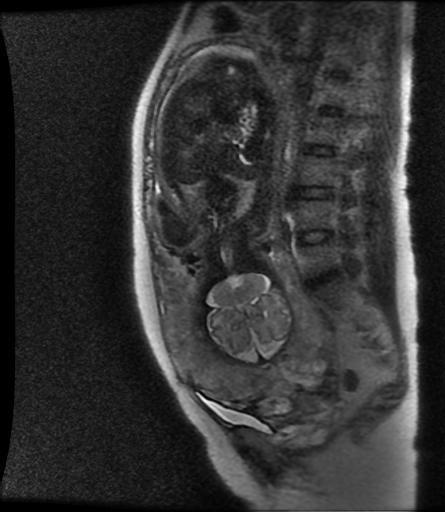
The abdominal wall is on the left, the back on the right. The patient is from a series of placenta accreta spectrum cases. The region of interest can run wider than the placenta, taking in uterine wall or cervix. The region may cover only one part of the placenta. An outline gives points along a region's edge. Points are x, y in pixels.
Sagittal MRI of a pregnant patient, single-shot fast spin echo.
The placental region of interest spans about 40% of the picture's height.
{"placental region of interest": "outline 154,230 192,276 198,334 224,357 256,368 273,366 294,337 296,314 274,252 286,239 296,272 333,327 339,364 333,404 312,420 277,425 185,382 163,338"}